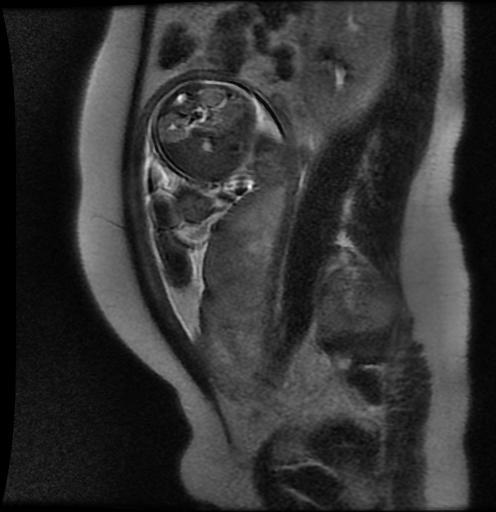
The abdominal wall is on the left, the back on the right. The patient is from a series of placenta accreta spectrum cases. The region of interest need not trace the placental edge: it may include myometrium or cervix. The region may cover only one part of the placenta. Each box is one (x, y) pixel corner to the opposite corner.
Sagittal MRI of the gravid uterus, single-shot turbo spin echo (ssh-TSE).
Measurements: At its thickest the placenta accreta region of interest measures about 35% of its long extent.
Position of the placenta accreta region of interest: box (198, 181) to (294, 397).